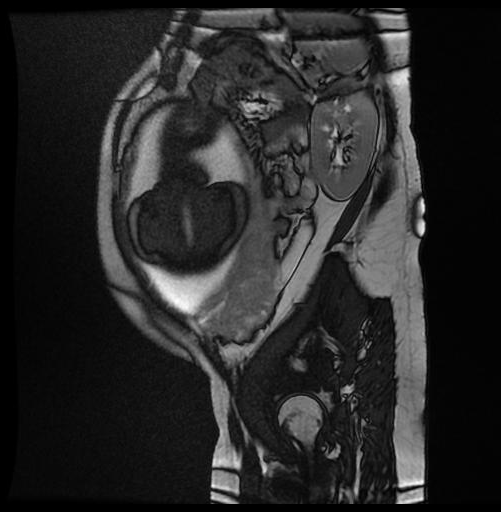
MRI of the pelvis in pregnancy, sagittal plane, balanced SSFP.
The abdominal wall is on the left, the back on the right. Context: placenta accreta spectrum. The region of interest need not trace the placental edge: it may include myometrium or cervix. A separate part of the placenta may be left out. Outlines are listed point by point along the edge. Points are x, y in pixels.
Position of the placenta accreta region of interest: outline (252, 149) (268, 195) (278, 266) (277, 296) (268, 319) (249, 339) (216, 341) (195, 316) (232, 270) (251, 223) (253, 182) (247, 156).
Measurements: The region is at most about 30% as thick as it is long.